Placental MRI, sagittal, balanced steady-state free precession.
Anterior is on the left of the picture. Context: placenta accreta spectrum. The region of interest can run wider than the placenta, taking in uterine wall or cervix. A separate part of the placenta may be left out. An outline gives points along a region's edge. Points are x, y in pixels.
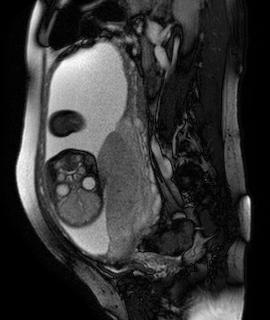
From top to bottom the placental region of interest covers roughly 45% of the picture.
Placental region of interest: outline (129, 127) (148, 130) (162, 206) (156, 228) (139, 242) (129, 258) (119, 264) (103, 263) (99, 260) (108, 254) (109, 246) (108, 197) (99, 155) (112, 132).